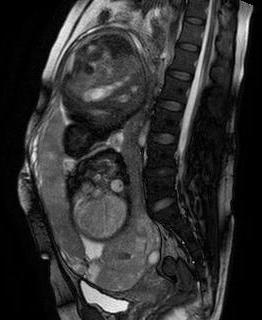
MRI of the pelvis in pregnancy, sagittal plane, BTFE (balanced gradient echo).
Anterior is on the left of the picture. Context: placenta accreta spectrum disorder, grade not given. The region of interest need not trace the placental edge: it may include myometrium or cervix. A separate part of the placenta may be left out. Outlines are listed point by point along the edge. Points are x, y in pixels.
Position of the region of interest for placenta accreta: outline 55,93 63,124 62,179 67,212 81,241 84,259 94,263 104,258 106,246 130,221 131,179 121,147 125,126 148,106 138,139 146,214 157,224 159,234 155,267 172,285 159,303 104,293 74,273 61,255 31,171 28,148 34,127.
The region fills about 13% of the picture. From top to bottom the region covers roughly 65% of the picture.